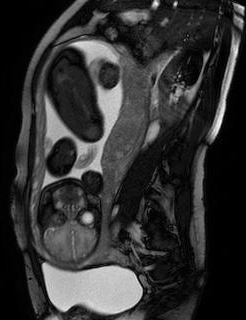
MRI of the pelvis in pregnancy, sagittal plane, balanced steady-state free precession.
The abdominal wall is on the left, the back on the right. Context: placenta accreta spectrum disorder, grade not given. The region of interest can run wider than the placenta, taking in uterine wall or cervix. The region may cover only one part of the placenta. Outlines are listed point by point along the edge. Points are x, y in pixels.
Position of the placental region of interest: outline 125,49 138,64 145,78 146,125 141,144 123,178 111,213 110,232 113,244 108,254 99,262 83,266 99,245 101,237 101,197 106,183 101,160 122,109 125,71 121,56.
- From top to bottom the region covers roughly 70% of the picture.
- It fills about 6% of the picture.